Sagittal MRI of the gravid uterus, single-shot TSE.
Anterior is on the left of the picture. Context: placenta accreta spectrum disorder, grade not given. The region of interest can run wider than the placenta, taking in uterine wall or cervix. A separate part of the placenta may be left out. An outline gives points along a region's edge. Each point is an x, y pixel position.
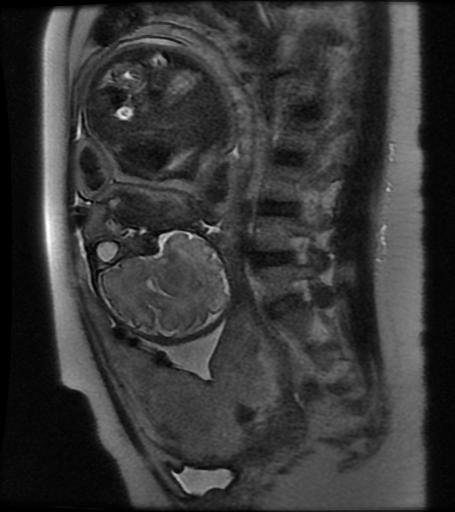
Position of the region of interest for placenta accreta: outline 234,210 246,281 268,335 285,347 285,372 304,432 295,450 275,460 195,462 149,439 135,418 99,344 82,284 116,339 207,385 231,318 234,280 222,225.
- The region fills about 9% of the picture.
- From top to bottom the region covers roughly 50% of the picture.